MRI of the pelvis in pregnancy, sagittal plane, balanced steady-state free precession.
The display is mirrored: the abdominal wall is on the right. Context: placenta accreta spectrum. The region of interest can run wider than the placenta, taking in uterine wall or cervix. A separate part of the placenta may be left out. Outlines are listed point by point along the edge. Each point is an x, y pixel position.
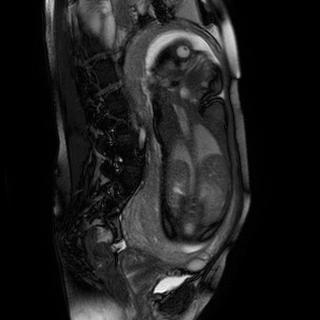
The placental region of interest is at most about 15% as thick as it is long. It fills about 7% of the picture.
{"placental region of interest": "outline 178,18 145,27 129,40 124,54 125,86 147,129 146,174 122,213 124,235 132,248 120,252 119,259 133,290 154,275 178,267 196,271 210,254 210,244 187,255 175,253 159,238 159,172 150,141 149,110 141,90 145,51 152,38 170,29 188,29 210,42 211,38"}